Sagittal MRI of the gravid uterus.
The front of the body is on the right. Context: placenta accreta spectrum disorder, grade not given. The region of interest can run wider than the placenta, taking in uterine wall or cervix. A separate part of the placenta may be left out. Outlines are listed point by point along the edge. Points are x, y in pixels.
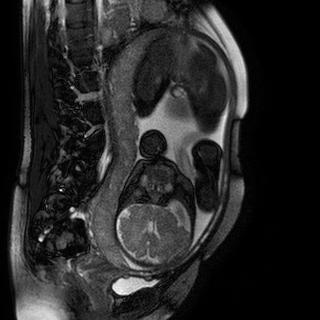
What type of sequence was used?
BTFE (balanced gradient echo).
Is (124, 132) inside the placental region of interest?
Yes, it is inside.
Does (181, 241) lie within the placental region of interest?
No, it is outside.
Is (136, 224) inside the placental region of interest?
No, it is outside.
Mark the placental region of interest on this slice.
Placental region of interest: outline 165,28 153,28 131,39 120,51 106,77 111,160 91,199 88,213 88,250 75,265 77,279 93,289 103,287 128,272 127,265 114,245 112,228 117,194 135,157 134,143 138,133 130,104 130,78 139,54 150,40 164,35.